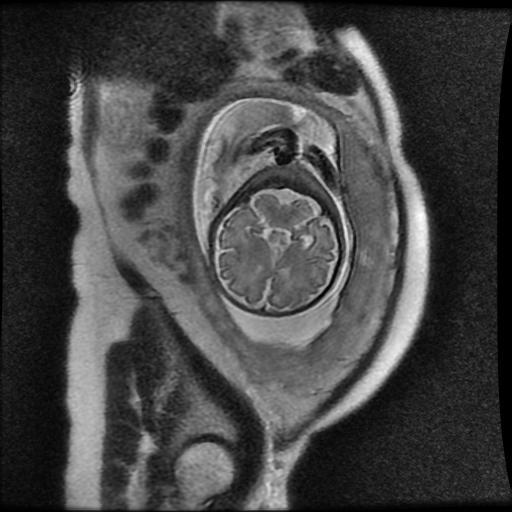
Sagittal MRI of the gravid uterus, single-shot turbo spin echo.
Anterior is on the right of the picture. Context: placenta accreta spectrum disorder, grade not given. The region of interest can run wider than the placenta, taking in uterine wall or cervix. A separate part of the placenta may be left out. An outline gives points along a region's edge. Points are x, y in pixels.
From top to bottom the region of interest for placenta accreta covers roughly 55% of the picture.
Region of interest for placenta accreta: outline (343, 119) (343, 191) (355, 236) (354, 255) (330, 330) (316, 348) (302, 353) (285, 354) (248, 342) (232, 342) (256, 382) (279, 392) (319, 391) (346, 376) (367, 344) (396, 276) (399, 209) (387, 170) (367, 141).